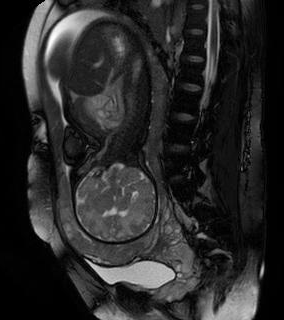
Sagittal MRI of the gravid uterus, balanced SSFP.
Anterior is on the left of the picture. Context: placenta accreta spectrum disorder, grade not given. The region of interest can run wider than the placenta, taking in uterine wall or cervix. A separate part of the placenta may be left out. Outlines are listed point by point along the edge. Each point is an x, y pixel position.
The placental region of interest takes up about 7% of the picture's area. It spans about 70% of the picture's height.
Position of the placental region of interest: outline (149, 49) (160, 63) (167, 85) (160, 118) (160, 155) (170, 200) (193, 251) (190, 266) (184, 270) (147, 257) (130, 263) (99, 265) (70, 243) (63, 231) (59, 214) (60, 169) (64, 175) (71, 218) (81, 232) (92, 240) (109, 246) (131, 244) (144, 237) (159, 220) (161, 198) (157, 178) (146, 154) (153, 99) (153, 62).